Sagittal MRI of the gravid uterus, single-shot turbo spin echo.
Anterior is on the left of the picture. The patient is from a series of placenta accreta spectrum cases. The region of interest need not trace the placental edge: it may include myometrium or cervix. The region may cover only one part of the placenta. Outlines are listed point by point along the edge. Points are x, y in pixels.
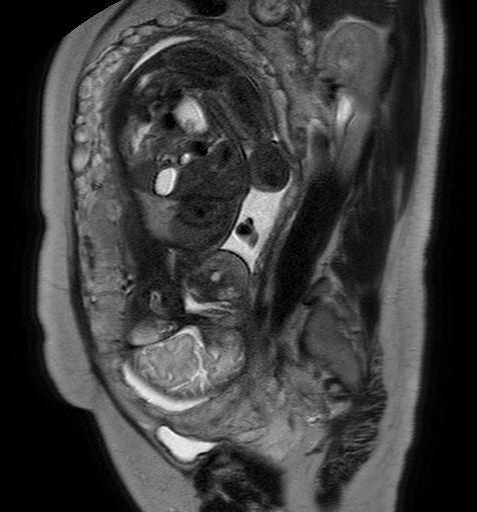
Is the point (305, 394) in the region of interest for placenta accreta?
No.
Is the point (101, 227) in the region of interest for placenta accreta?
Yes, it is inside.
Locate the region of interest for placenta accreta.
Region of interest for placenta accreta: outline (108, 160) (123, 265) (120, 371) (127, 385) (163, 415) (186, 412) (213, 400) (262, 354) (264, 393) (247, 414) (212, 428) (180, 431) (131, 399) (111, 370) (91, 331) (77, 223) (89, 179).